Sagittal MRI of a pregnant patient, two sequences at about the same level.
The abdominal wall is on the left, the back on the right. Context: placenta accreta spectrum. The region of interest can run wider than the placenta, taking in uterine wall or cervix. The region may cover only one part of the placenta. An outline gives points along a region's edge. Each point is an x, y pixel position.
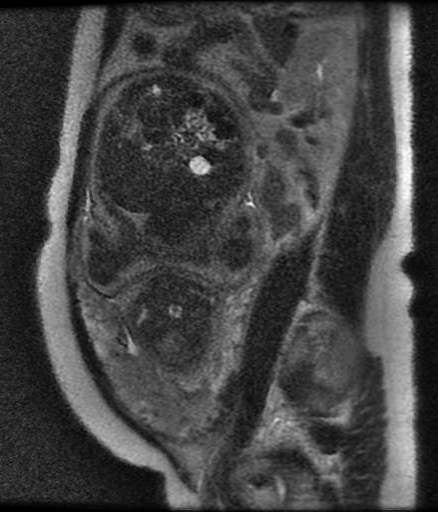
Image 1, single-shot turbo spin echo (ssh-TSE): placenta accreta region of interest, outline 73,278 83,282 116,318 124,347 137,359 160,365 195,389 206,384 221,387 203,433 185,436 152,428 124,400 102,368 89,338.
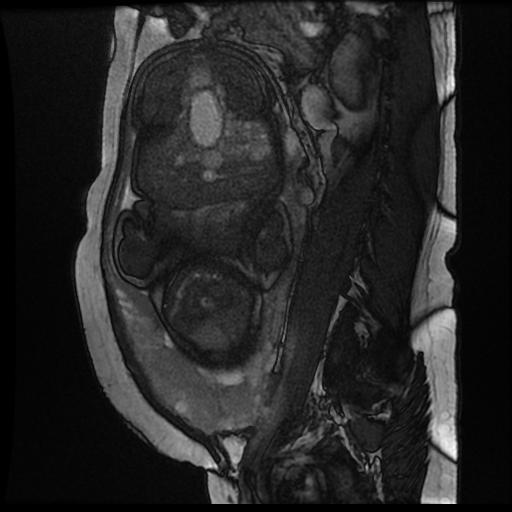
Image 2, BTFE (balanced gradient echo): region of interest, outline 107,272 140,295 154,312 166,342 191,363 201,379 234,386 271,367 267,396 255,419 246,425 200,429 161,404 135,357.